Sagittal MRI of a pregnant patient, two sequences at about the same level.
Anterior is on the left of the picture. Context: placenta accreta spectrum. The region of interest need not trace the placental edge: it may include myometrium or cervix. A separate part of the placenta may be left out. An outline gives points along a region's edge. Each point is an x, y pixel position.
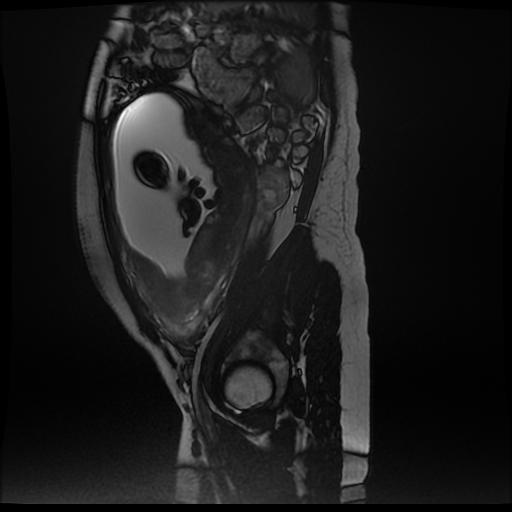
Image 1, balanced SSFP: placenta accreta region of interest, outline 195,103 203,103 241,149 253,192 228,285 196,345 170,338 148,317 121,263 121,247 126,243 169,280 187,281 186,266 198,231 211,213 219,210 220,202 218,172 187,126 188,108.
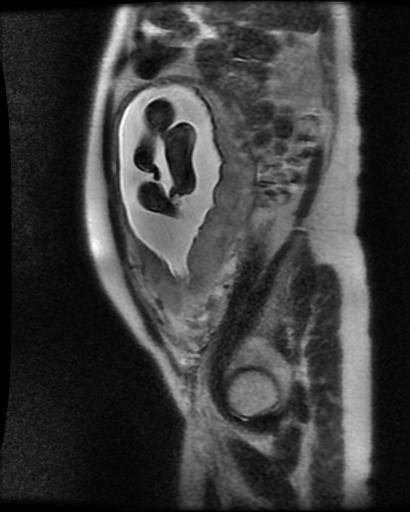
Image 2, single-shot turbo spin echo: region of interest, outline 198,85 212,87 242,113 252,154 253,195 232,283 211,340 192,350 170,342 150,315 127,274 123,238 128,230 166,264 170,276 182,287 189,282 189,252 213,206 214,189 227,160 220,149 212,110.